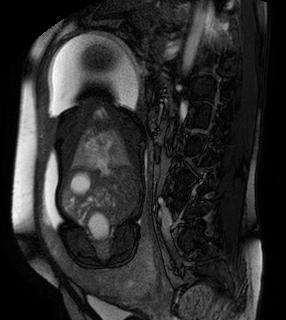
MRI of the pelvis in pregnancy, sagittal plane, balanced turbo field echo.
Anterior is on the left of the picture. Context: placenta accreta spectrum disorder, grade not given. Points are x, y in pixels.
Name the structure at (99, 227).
Fetal trunk.
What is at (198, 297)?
Rectum or sigmoid colon.
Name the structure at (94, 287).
Placenta.